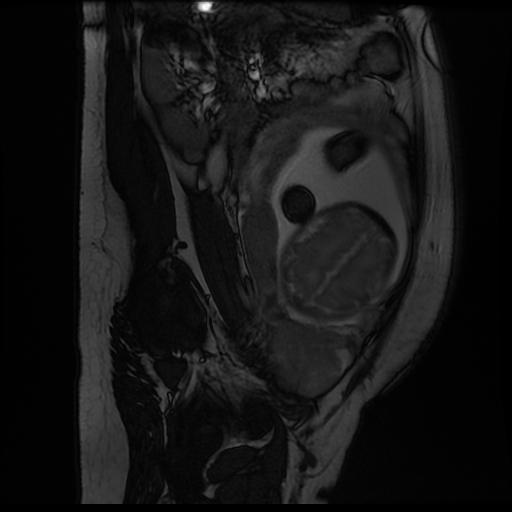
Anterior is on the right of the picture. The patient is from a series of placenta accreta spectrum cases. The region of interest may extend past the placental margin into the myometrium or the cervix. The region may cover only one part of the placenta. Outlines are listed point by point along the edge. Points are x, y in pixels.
Placental MRI, sagittal, balanced turbo field echo.
Position of the placental region of interest: outline 318,106 296,106 257,120 239,156 236,175 241,240 256,289 253,330 259,351 272,381 293,394 316,398 349,368 387,295 366,310 357,327 298,322 278,300 270,192 276,172 304,131 335,125 341,115.
- The region takes up about 6% of the picture's area.
- It is at most about 25% as thick as it is long.